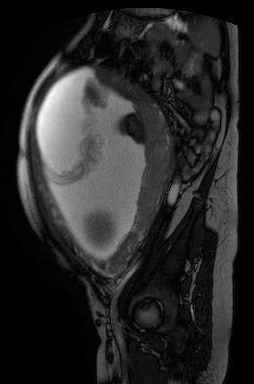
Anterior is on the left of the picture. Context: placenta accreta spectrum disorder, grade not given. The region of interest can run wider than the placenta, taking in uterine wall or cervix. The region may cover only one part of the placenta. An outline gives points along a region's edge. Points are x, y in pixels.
Sagittal MRI of a pregnant patient, BTFE (balanced gradient echo).
The placenta accreta region of interest spans about 45% of the picture's height.
{"placenta accreta region of interest": "outline (148, 100) (155, 102) (167, 121) (175, 155) (170, 182) (149, 230) (130, 264) (114, 276) (105, 276) (95, 268) (115, 253) (135, 225) (146, 168) (146, 130) (136, 101)"}